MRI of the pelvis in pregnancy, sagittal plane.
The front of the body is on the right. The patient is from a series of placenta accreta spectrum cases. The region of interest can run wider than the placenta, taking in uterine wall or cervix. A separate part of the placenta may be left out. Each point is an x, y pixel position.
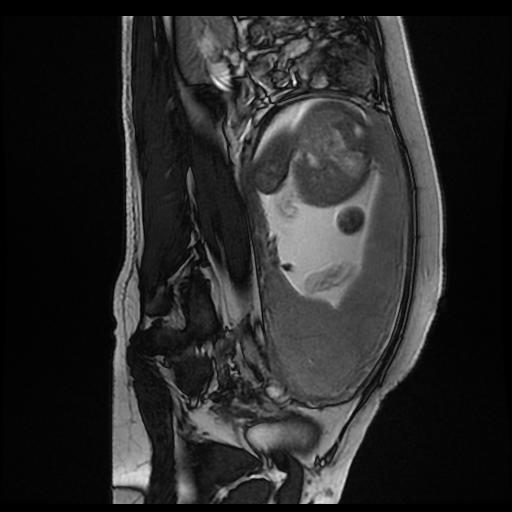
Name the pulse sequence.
BTFE (balanced gradient echo).
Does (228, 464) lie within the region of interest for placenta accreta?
No.
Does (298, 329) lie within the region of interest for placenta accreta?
Yes, it is inside.